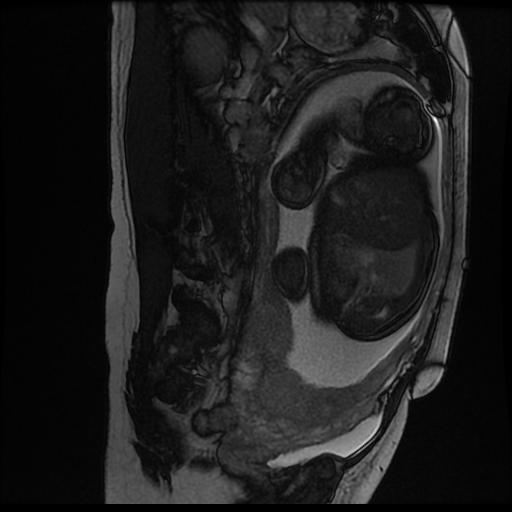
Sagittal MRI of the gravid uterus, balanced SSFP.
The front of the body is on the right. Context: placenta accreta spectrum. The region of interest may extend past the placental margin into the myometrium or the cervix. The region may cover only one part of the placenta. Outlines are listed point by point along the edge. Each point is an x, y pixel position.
Measurements: The placenta accreta region of interest fills about 5% of the picture. It spans about 35% of the picture's height.
Position of the placenta accreta region of interest: outline (257, 276) (247, 283) (230, 372) (235, 427) (249, 448) (278, 455) (321, 443) (376, 412) (413, 349) (411, 336) (351, 386) (303, 386) (282, 364) (289, 336) (286, 300).